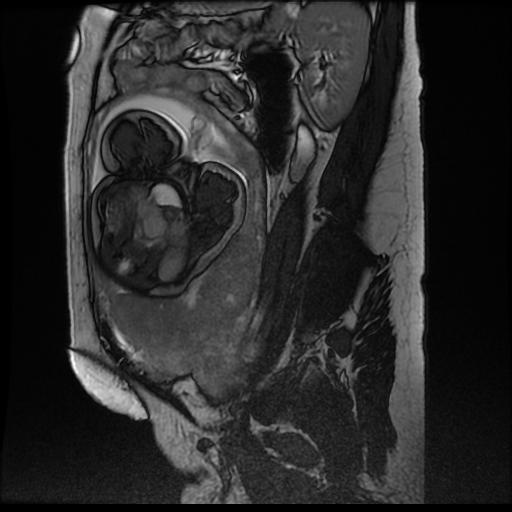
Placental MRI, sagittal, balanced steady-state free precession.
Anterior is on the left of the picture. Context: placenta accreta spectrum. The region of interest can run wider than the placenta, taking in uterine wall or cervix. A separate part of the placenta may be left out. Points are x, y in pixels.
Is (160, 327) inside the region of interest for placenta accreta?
Yes, it is inside.
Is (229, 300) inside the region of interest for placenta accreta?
Yes.
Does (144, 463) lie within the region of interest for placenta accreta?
No, it is outside.